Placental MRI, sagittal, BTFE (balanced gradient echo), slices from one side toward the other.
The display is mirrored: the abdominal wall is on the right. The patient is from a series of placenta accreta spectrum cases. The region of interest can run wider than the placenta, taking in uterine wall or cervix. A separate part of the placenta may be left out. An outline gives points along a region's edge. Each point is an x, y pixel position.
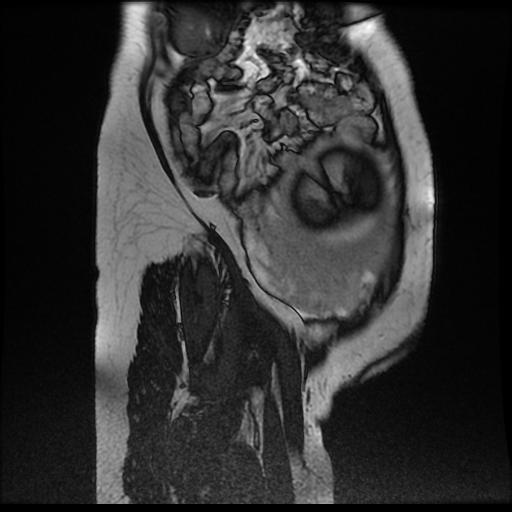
Image 1: placenta accreta region of interest, outline (293, 174) (269, 191) (254, 190) (244, 198) (239, 223) (247, 260) (261, 285) (294, 304) (304, 317) (349, 311) (371, 289) (384, 263) (397, 223) (398, 193) (383, 217) (365, 230) (337, 240) (312, 239) (289, 205).
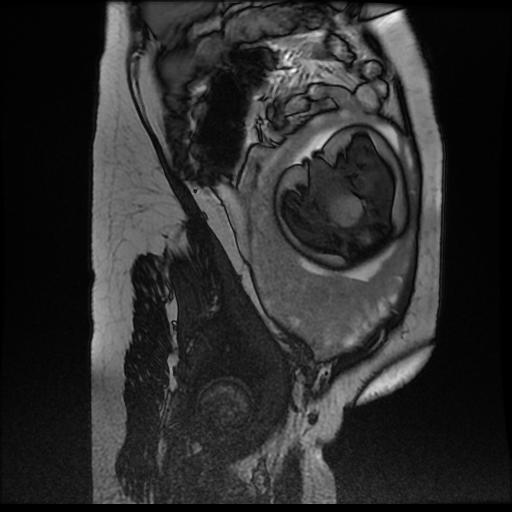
Image 2: region of interest, outline (313, 124) (268, 158) (255, 187) (249, 246) (258, 293) (270, 320) (303, 340) (317, 361) (341, 353) (366, 336) (397, 303) (413, 228) (374, 278) (323, 279) (307, 270) (279, 235) (269, 201) (276, 172) (311, 133).
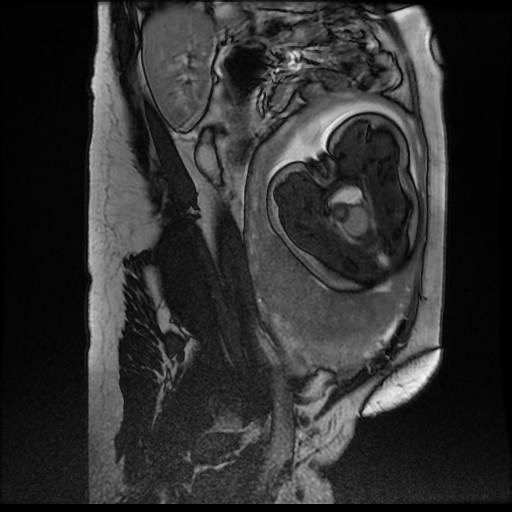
Image 3: region of interest, outline (295, 124) (265, 142) (248, 161) (246, 257) (251, 286) (261, 316) (294, 375) (316, 365) (341, 377) (364, 366) (387, 344) (408, 293) (412, 267) (385, 291) (344, 294) (312, 280) (283, 252) (265, 209) (264, 177).
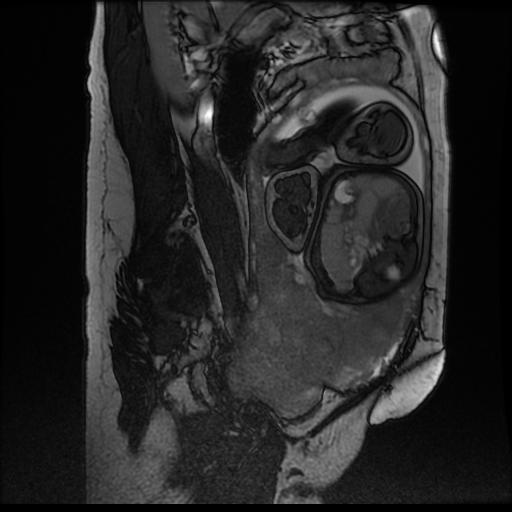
Image 4: region of interest, outline (249, 164) (250, 286) (223, 378) (232, 393) (299, 424) (322, 404) (323, 387) (346, 395) (380, 379) (419, 301) (421, 273) (411, 289) (384, 304) (325, 303) (273, 239).
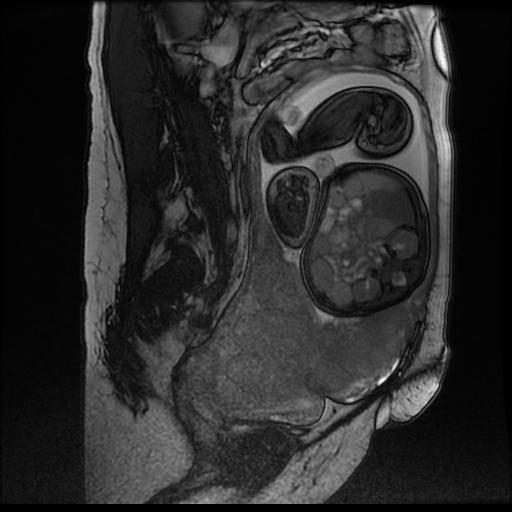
Image 5: region of interest, outline (252, 204) (244, 279) (215, 328) (197, 348) (182, 352) (172, 371) (177, 399) (202, 423) (221, 429) (245, 420) (314, 422) (326, 396) (345, 402) (363, 397) (406, 353) (420, 315) (421, 291) (359, 323) (314, 320) (293, 264).
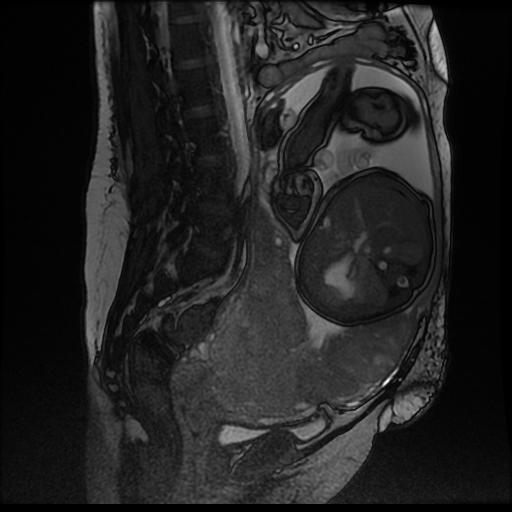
Image 6: region of interest, outline (254, 204) (245, 268) (203, 337) (179, 357) (175, 391) (184, 412) (198, 423) (249, 428) (301, 426) (322, 404) (351, 412) (393, 378) (423, 311) (406, 309) (384, 321) (334, 330) (309, 347) (292, 292) (286, 236).
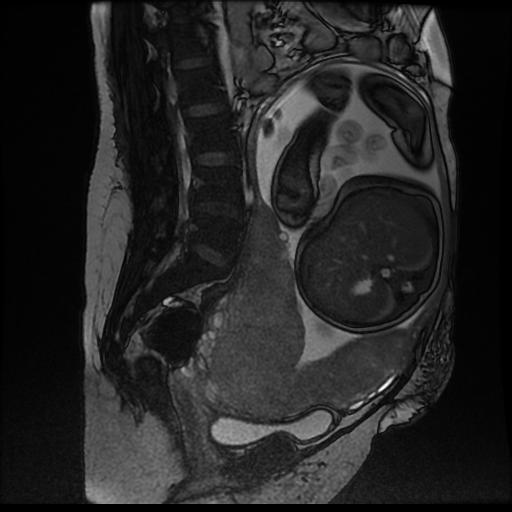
Image 7: region of interest, outline (261, 201) (254, 201) (251, 233) (233, 279) (195, 350) (172, 370) (174, 388) (208, 422) (221, 415) (281, 425) (319, 404) (353, 413) (401, 375) (413, 354) (412, 336) (408, 329) (382, 332) (333, 356) (293, 365) (303, 339) (294, 280) (278, 221).
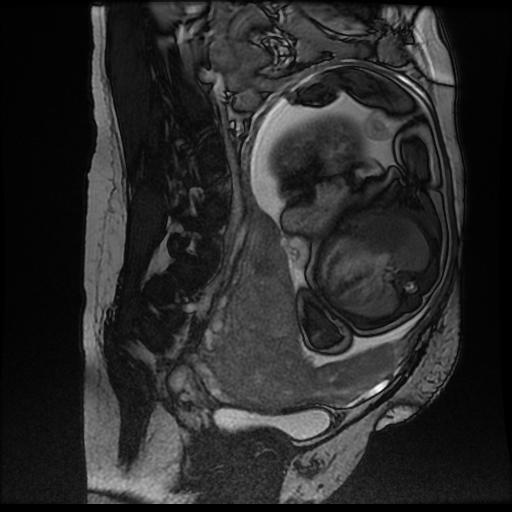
Image 8: region of interest, outline (250, 207) (247, 243) (197, 338) (173, 362) (170, 393) (194, 412) (267, 414) (308, 405) (353, 408) (367, 401) (391, 383) (393, 343) (317, 366) (300, 336) (279, 228).
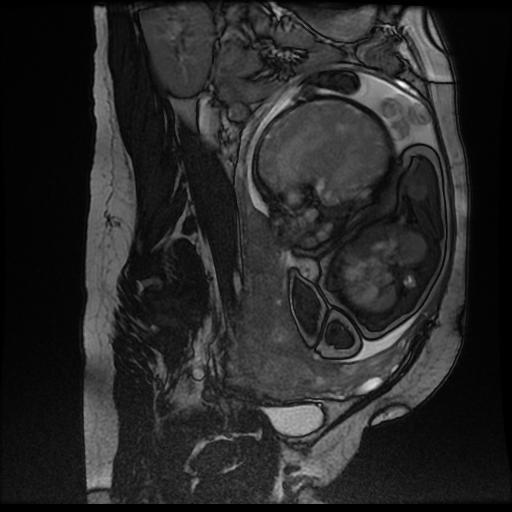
Image 9: region of interest, outline (237, 187) (242, 309) (236, 341) (227, 357) (227, 391) (241, 398) (282, 404) (307, 398) (341, 400) (383, 386) (407, 353) (408, 332) (396, 346) (358, 363) (336, 363) (310, 349) (295, 330) (288, 308) (282, 252) (271, 242) (263, 216) (247, 204).
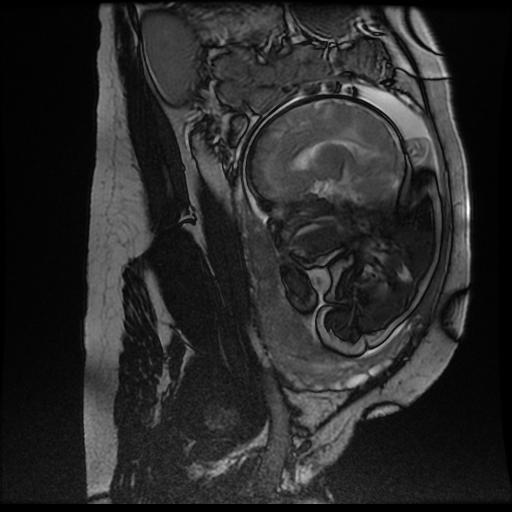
Image 10: region of interest, outline (242, 197) (235, 213) (250, 283) (251, 320) (290, 388) (346, 391) (390, 365) (408, 337) (407, 325) (391, 343) (363, 358) (340, 358) (314, 339) (310, 326) (284, 296) (270, 237).
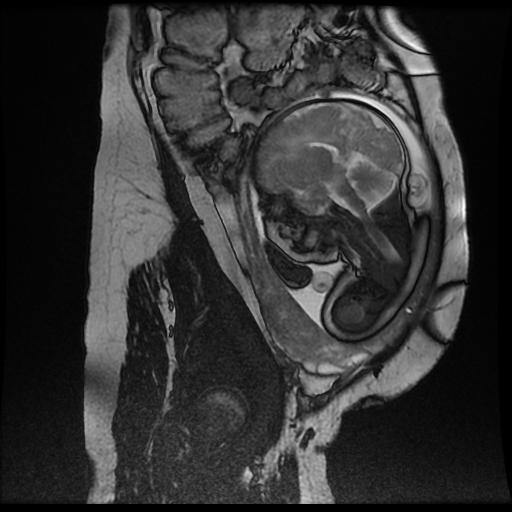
Image 11: region of interest, outline (240, 195) (241, 220) (258, 302) (273, 342) (289, 359) (318, 376) (336, 374) (361, 365) (409, 322) (409, 302) (389, 327) (360, 341) (345, 342) (318, 326) (263, 258) (254, 225).
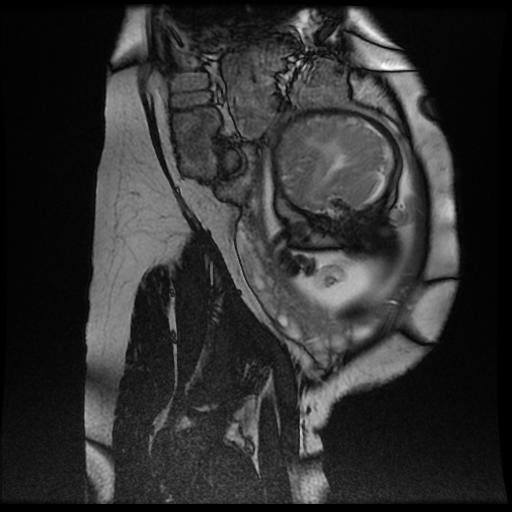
Image 12: region of interest, outline (254, 181) (235, 233) (245, 278) (266, 312) (317, 361) (351, 353) (372, 331) (383, 305) (362, 321) (332, 317) (293, 285) (265, 246).